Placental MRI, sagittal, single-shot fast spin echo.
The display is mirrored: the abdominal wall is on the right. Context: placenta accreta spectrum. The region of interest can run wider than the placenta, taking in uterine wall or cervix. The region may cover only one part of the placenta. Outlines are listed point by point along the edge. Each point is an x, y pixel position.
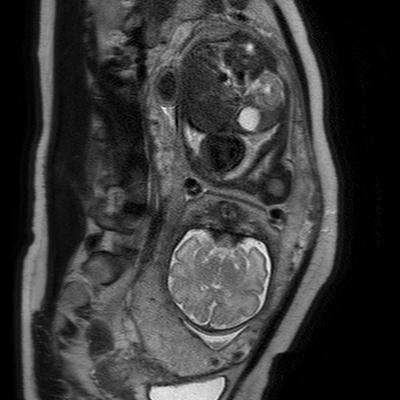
- From top to bottom the region of interest for placenta accreta covers roughly 65% of the picture.
- It takes up about 8% of the picture's area.
Position of the region of interest for placenta accreta: outline (156, 108) (151, 125) (161, 189) (159, 217) (145, 258) (126, 295) (123, 324) (133, 344) (169, 374) (213, 373) (249, 354) (292, 281) (315, 228) (317, 188) (301, 165) (289, 204) (273, 298) (229, 346) (216, 350) (179, 322) (161, 292) (159, 259) (180, 206) (180, 176) (172, 154) (169, 124).